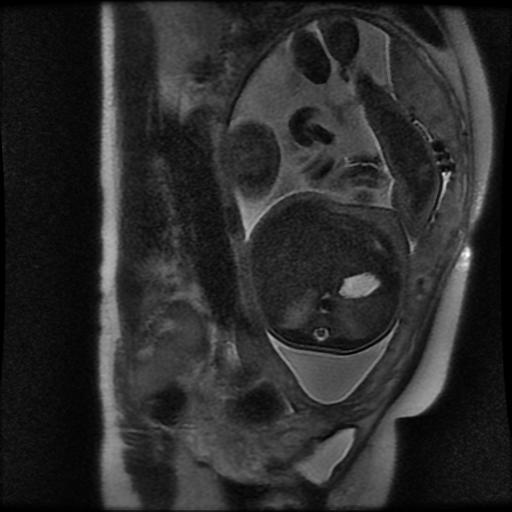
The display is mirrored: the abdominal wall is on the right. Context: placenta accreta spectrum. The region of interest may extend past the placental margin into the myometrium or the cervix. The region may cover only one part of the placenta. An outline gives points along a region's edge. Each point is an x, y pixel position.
Sagittal MRI of a pregnant patient, two sequences at about the same level.
Image 1, single-shot turbo spin echo (ssh-TSE): placenta accreta region of interest, outline (396, 25) (390, 42) (393, 87) (456, 164) (448, 196) (412, 256) (407, 313) (392, 341) (344, 402) (329, 405) (300, 392) (297, 412) (284, 425) (296, 438) (317, 437) (373, 409) (403, 366) (456, 236) (467, 184) (467, 137) (456, 95) (435, 61).
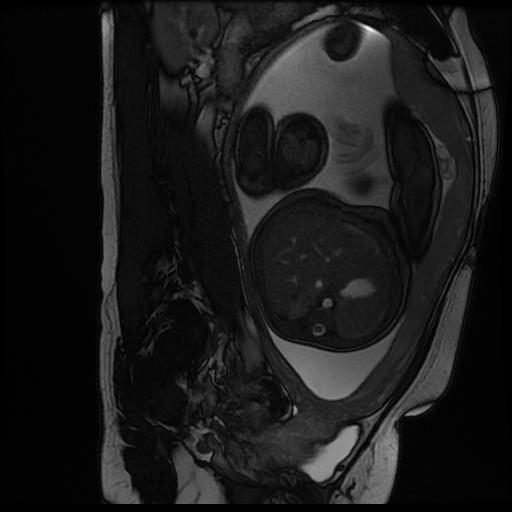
Image 2, balanced SSFP: region of interest, outline (400, 33) (396, 37) (395, 55) (397, 88) (412, 110) (449, 150) (458, 169) (456, 179) (435, 241) (416, 272) (409, 311) (401, 331) (387, 358) (358, 391) (334, 402) (321, 401) (305, 388) (281, 356) (265, 345) (275, 375) (297, 407) (287, 421) (288, 432) (296, 442) (312, 444) (321, 441) (346, 422) (369, 415) (390, 398) (426, 331) (464, 240) (475, 183) (466, 119) (452, 94) (436, 81) (422, 56).